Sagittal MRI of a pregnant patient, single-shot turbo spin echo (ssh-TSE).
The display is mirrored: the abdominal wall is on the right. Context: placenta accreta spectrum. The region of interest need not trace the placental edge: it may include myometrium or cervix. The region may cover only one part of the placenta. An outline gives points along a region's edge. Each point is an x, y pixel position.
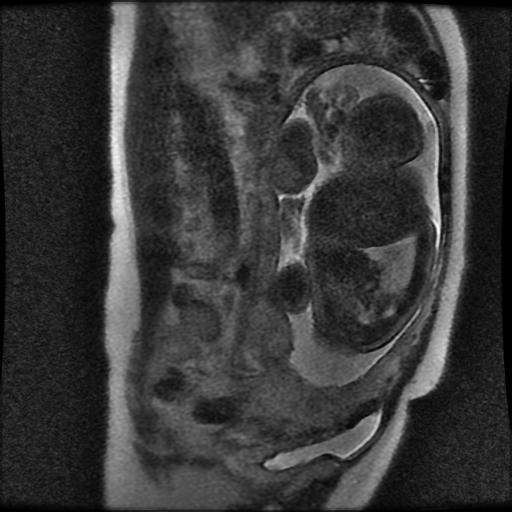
Position of the placental region of interest: outline (262, 183) (253, 199) (253, 259) (226, 376) (240, 403) (235, 435) (264, 450) (354, 425) (375, 411) (439, 285) (377, 364) (353, 383) (311, 391) (288, 359) (284, 319) (272, 293) (274, 195).
- The region spans about 50% of the picture's height.
- It takes up about 6% of the picture's area.